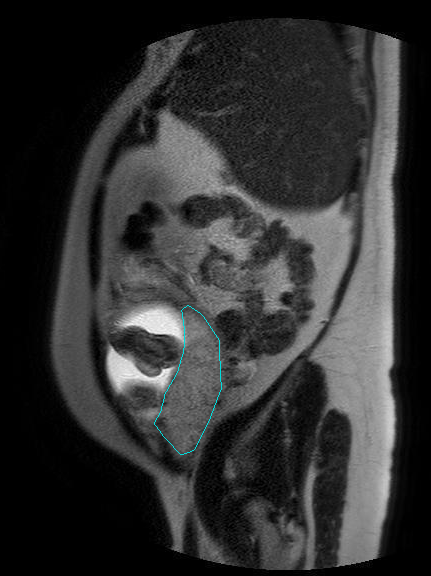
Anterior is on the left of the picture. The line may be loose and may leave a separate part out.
Sagittal MRI of the gravid uterus, single-shot fast spin echo, with an outline drawn in.
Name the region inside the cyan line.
The region of interest for placenta accreta. It spans about 25% of the picture's height. It fills about 2% of the picture.